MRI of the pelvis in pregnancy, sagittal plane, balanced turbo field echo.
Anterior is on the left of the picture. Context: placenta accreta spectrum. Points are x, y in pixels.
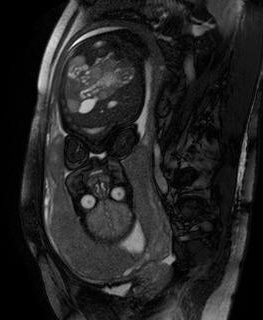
Position of the maternal bowel: (172, 26).
Position of the paraspinal muscle: (242, 58) and (229, 148).
Position of the fetal brain: (108, 218).
Position of the placenta: (76, 238).
Position of the amniotic fluid: (133, 241).
Position of the pubic bone: (88, 295).